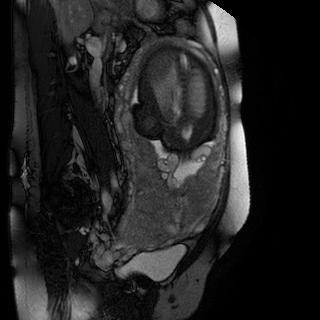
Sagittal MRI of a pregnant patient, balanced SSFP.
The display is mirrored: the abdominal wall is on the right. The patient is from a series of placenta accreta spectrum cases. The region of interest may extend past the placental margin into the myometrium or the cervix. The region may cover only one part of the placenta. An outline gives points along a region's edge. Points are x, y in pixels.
Placenta accreta region of interest: outline 119,116 118,137 130,195 117,225 117,236 122,255 130,259 143,248 155,250 187,239 208,223 224,171 225,137 213,146 194,177 190,175 180,187 172,188 155,167 157,154 151,144 131,128 128,117.
Measurements: The region spans about 45% of the picture's height.